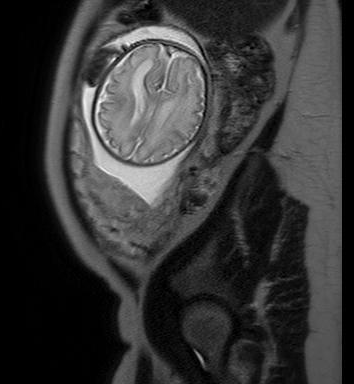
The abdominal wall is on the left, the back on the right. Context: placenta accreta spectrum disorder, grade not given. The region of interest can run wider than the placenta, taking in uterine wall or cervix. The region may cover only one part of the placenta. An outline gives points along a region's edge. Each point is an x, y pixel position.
Placental MRI, sagittal, single-shot turbo spin echo.
{"region of interest for placenta accreta": "outline 93,166 148,203 151,231 135,244 115,243 87,215 75,192 75,178 83,168"}
At its thickest the region measures about 55% of its long extent. It spans about 20% of the picture's height.